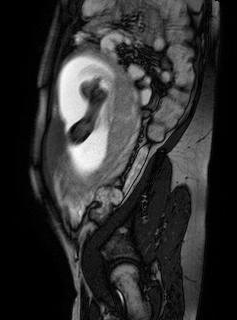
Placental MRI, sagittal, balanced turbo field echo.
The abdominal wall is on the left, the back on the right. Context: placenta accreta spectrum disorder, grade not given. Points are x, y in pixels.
Position of the amniotic fluid: (78, 70), (72, 106) and (87, 155).
Position of the placenta: (123, 83).
Position of the maternal bowel: (170, 110).
Position of the iliopsoas muscle: (95, 244).